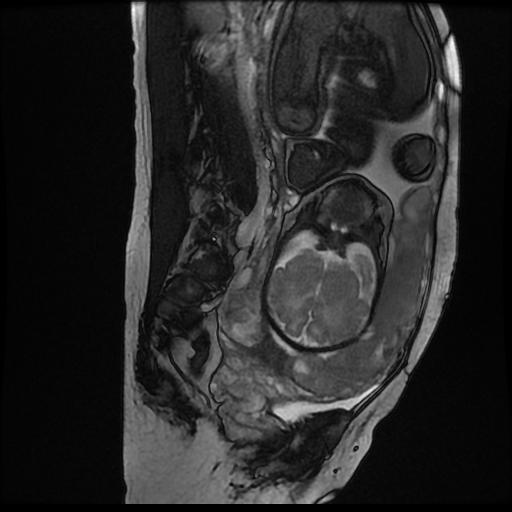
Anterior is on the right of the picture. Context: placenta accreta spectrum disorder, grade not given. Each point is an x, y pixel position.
Sagittal MRI of the gravid uterus, balanced turbo field echo.
Fetal trunk: (415, 64) and (353, 125).
Fetal limb: (292, 94).
Paraspinal muscle: (173, 113) and (170, 199).
Placenta: (408, 263).
Fetal brain: (297, 295).
Pubic bone: (308, 458).
Subcutaneous fat: (165, 467).